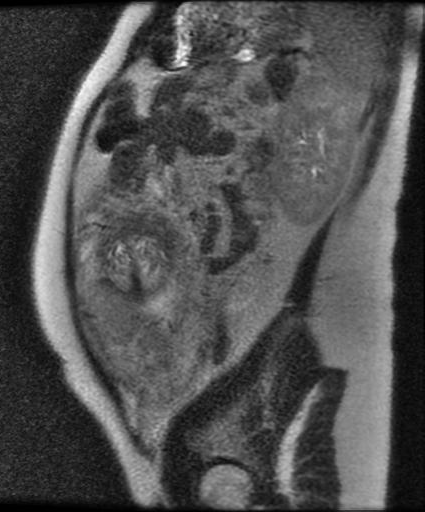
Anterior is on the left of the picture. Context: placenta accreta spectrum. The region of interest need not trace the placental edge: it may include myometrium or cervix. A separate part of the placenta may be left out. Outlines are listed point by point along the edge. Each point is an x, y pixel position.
Sagittal MRI of a pregnant patient, single-shot turbo spin echo (ssh-TSE).
Placental region of interest: outline 192,269 204,270 213,301 201,361 184,396 159,403 133,392 104,365 84,327 76,289 90,272 102,289 147,318 173,324.
The region fills about 5% of the picture.